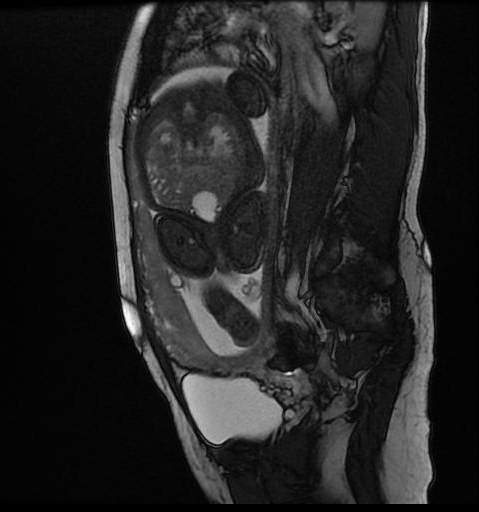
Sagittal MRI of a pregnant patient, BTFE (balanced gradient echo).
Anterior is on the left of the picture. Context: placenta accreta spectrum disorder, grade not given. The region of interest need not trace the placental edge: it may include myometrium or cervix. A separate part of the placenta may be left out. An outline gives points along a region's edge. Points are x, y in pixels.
Measurements: From top to bottom the region of interest for placenta accreta covers roughly 50% of the picture. It takes up about 3% of the picture's area.
Position of the region of interest for placenta accreta: outline 137,117 135,147 140,189 150,231 172,289 209,351 215,355 236,356 256,346 264,315 274,350 257,370 233,378 187,370 167,354 157,333 141,271 127,162 130,124.